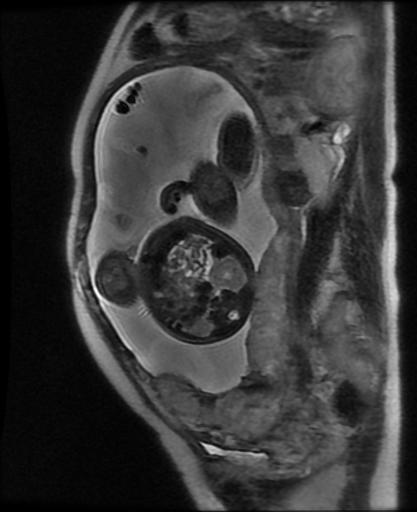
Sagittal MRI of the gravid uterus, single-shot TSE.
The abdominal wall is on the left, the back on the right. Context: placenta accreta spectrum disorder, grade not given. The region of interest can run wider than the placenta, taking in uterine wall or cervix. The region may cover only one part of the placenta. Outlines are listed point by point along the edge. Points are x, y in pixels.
- The placental region of interest fills about 8% of the picture.
- At its thickest the region measures about 35% of its long extent.
Position of the placental region of interest: outline 283,222 292,243 288,310 303,332 311,370 327,393 326,414 337,439 315,454 278,464 263,449 224,450 194,438 155,391 152,379 158,374 173,374 203,392 219,394 238,390 253,376 248,343 251,298 262,256.